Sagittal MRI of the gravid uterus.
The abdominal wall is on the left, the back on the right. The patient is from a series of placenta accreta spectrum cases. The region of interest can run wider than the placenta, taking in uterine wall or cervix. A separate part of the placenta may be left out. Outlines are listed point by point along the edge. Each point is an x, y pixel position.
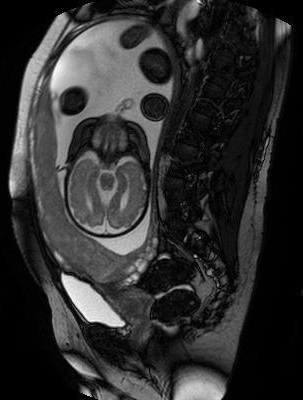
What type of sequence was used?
BTFE (balanced gradient echo).
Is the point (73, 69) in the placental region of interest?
No, it is outside.
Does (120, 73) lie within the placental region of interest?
No.
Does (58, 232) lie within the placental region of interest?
Yes, it lies within the region.
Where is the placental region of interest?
Placental region of interest: outline (44, 77) (56, 146) (56, 188) (65, 218) (80, 235) (125, 257) (139, 250) (158, 226) (157, 251) (142, 274) (122, 289) (100, 287) (65, 272) (52, 256) (39, 225) (30, 177) (28, 130) (32, 94).